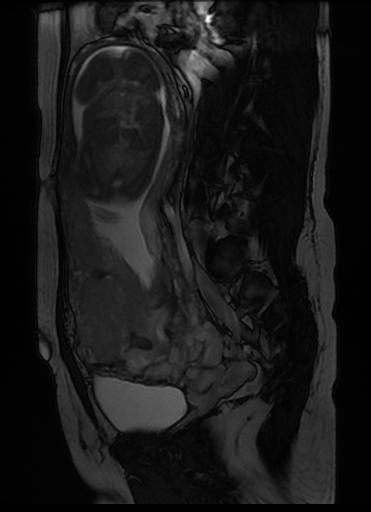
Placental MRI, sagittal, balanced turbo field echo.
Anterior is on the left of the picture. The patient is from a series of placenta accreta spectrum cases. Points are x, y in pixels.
Position of the maternal bowel: (195, 64).
Position of the paraspinal muscle: (285, 100) and (283, 195).
Position of the fetal trunk: (148, 115).
Position of the placenta: (100, 296).
Position of the gluteal muscle: (297, 332) and (239, 448).
Position of the subcutaneous fat: (307, 474).